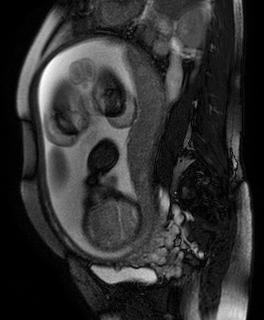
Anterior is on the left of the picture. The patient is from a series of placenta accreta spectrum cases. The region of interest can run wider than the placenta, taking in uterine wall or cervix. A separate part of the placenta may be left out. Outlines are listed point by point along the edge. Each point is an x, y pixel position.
Sagittal MRI of the gravid uterus, balanced SSFP.
The placenta accreta region of interest spans about 70% of the picture's height.
Position of the placenta accreta region of interest: outline 129,42 152,57 163,79 166,109 154,175 158,191 158,222 163,233 144,257 127,261 122,259 137,242 143,224 143,212 130,170 128,150 140,106 129,58.